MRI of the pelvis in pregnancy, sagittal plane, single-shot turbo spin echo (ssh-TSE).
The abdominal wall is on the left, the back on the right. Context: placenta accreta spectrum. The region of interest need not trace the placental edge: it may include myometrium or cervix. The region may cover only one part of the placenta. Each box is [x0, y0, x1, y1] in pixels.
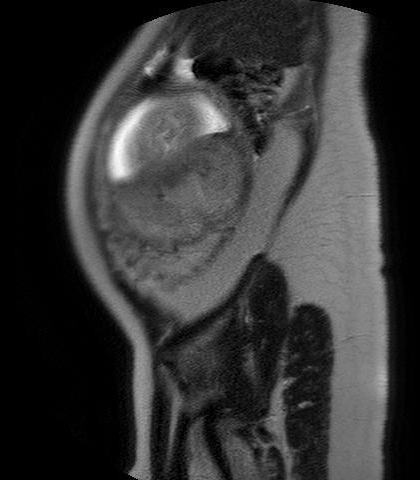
Placental region of interest: box [101, 131, 246, 279].
Measurements: The region is at most about 60% as thick as it is long.